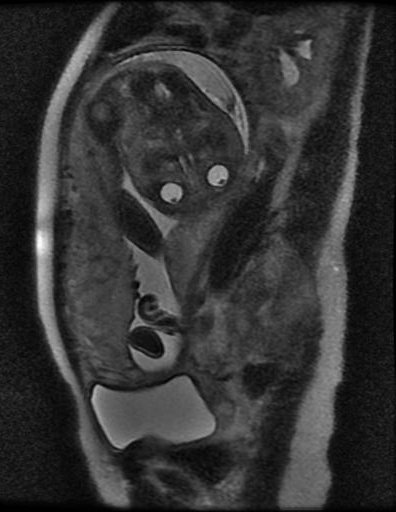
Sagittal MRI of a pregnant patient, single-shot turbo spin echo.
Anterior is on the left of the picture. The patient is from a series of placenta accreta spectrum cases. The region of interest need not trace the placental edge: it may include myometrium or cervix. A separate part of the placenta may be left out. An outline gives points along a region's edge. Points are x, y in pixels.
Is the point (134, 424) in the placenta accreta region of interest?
No, it lies outside the region.
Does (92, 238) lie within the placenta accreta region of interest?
Yes, it is inside.
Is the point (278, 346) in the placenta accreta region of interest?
No.
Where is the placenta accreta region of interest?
Placenta accreta region of interest: outline 93,79 84,103 85,126 117,165 120,224 133,269 131,328 124,335 129,355 142,371 175,370 179,374 160,384 116,387 96,377 80,349 68,311 63,270 67,136 72,114.